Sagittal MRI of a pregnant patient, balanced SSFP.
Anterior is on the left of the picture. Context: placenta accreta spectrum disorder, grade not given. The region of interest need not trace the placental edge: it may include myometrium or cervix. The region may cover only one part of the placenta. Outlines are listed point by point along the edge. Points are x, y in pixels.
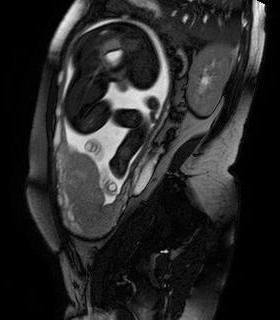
The placental region of interest is at most about 45% as thick as it is long. It fills about 4% of the picture.
Placental region of interest: outline 68,148 87,156 94,164 99,175 101,204 114,203 122,187 129,181 118,222 95,238 80,236 65,224 62,217 57,187 58,163.